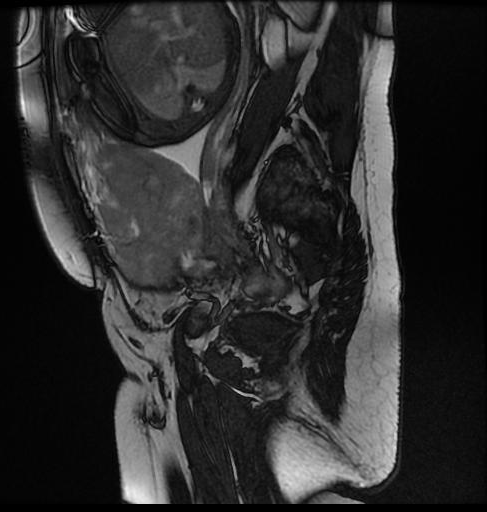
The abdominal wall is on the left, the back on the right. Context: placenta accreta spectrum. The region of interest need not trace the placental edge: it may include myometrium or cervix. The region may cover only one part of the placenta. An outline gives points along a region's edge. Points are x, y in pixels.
Placental MRI, sagittal, balanced SSFP.
{"region of interest for placenta accreta": "outline 235,106 229,211 244,257 235,275 217,285 191,279 173,289 130,284 104,247 78,174 80,159 93,142 110,138 153,150 198,182 212,123"}
The region is at most about 55% as thick as it is long. It takes up about 8% of the picture's area.